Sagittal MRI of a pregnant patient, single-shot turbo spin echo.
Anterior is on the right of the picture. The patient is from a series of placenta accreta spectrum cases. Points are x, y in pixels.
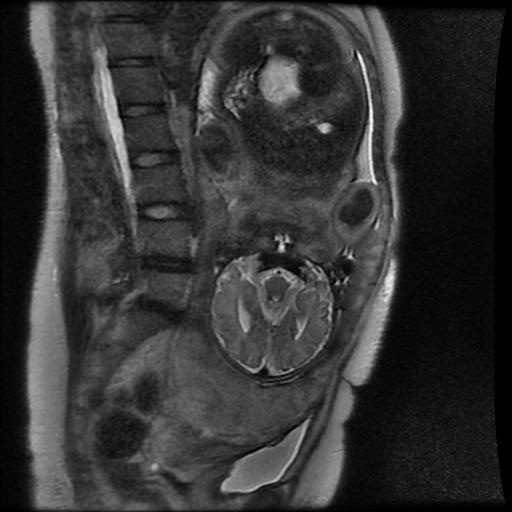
Position of the fetal limb: (321, 50).
Position of the fetal trunk: (280, 83), (266, 141), (323, 156) and (265, 204).
Position of the maternal vertebral body: (152, 131).
Position of the myometrium: (204, 262).
Position of the fetal brain: (261, 339).
Position of the rectum or sigmoid colon: (119, 434).